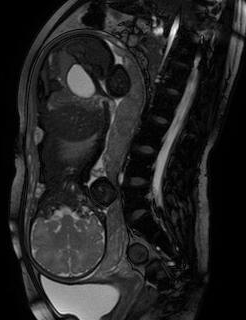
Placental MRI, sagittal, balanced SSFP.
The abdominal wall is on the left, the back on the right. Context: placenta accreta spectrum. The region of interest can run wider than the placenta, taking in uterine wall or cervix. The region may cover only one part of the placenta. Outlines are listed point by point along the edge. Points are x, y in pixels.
- The placental region of interest spans about 80% of the picture's height.
- It is at most about 10% as thick as it is long.
Position of the placental region of interest: outline 112,37 118,38 131,54 143,80 144,99 141,113 117,175 122,217 128,234 127,255 131,267 142,276 141,286 136,293 124,282 84,282 94,275 106,255 108,213 119,198 106,172 104,160 113,120 131,88 131,75 125,58 116,52.